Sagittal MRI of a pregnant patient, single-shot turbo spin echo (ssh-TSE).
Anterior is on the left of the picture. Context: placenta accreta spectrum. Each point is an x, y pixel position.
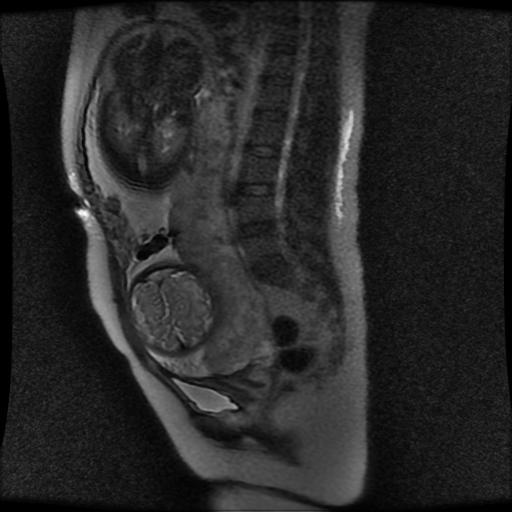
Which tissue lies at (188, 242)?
Placenta.
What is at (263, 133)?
Maternal vertebral body.
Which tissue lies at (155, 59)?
Fetal trunk.